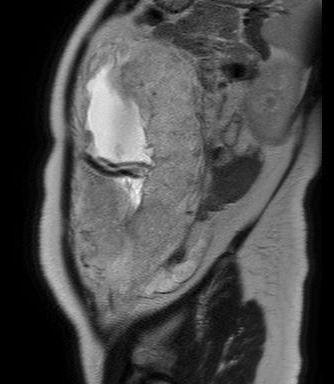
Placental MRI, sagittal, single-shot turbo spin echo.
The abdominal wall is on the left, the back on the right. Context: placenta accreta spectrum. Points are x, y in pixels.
Maternal kidney: (278, 83) and (272, 118).
Placenta: (101, 195).